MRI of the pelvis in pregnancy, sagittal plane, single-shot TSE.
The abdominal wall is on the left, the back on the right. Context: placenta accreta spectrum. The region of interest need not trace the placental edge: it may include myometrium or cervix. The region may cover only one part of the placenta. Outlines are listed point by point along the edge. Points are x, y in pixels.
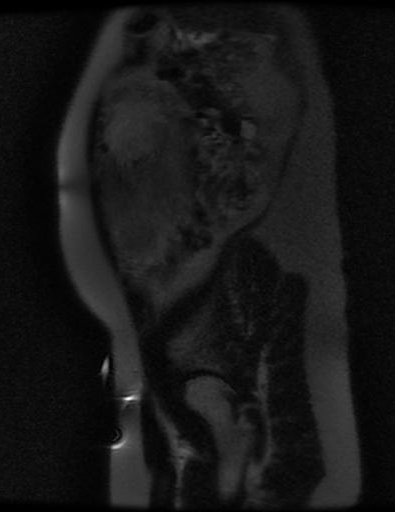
- The placenta accreta region of interest fills about 5% of the picture.
Placenta accreta region of interest: outline 178,114 190,137 192,226 172,240 163,262 121,262 95,187 101,139 122,177 133,180.